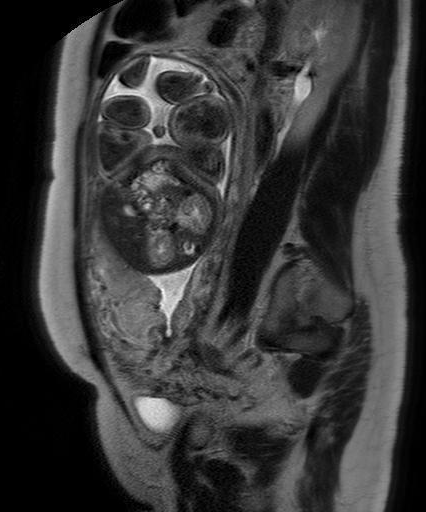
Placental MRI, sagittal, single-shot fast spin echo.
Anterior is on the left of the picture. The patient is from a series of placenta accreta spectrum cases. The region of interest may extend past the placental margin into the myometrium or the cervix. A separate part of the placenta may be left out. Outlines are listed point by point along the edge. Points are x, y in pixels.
{"placental region of interest": "outline 98,209 101,239 154,285 152,299 164,315 169,336 175,331 173,313 182,302 195,266 225,246 193,337 197,358 217,374 217,385 205,401 175,401 145,390 116,362 98,329 86,287 88,249"}
The region spans about 40% of the picture's height. It fills about 6% of the picture.